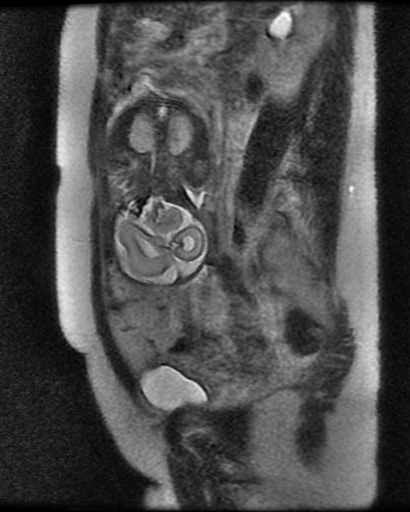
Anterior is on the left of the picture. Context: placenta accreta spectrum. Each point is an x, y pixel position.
MRI of the pelvis in pregnancy, sagittal plane, single-shot fast spin echo.
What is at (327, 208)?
Paraspinal muscle.
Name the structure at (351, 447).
Subcutaneous fat.
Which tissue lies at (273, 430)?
Gluteal muscle.
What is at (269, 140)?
Iliopsoas muscle.